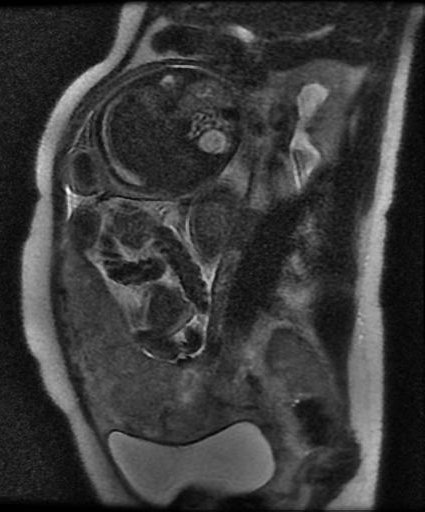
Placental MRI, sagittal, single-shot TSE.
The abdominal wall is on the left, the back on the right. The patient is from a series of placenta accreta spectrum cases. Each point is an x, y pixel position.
Fetal trunk: (157, 161).
Iliopsoas muscle: (263, 255).
Fetal limb: (150, 269).
Placenta: (94, 307) and (187, 383).
Paraspinal muscle: (333, 312).
Subcutaneous fat: (361, 401).
Maternal bladder: (232, 460).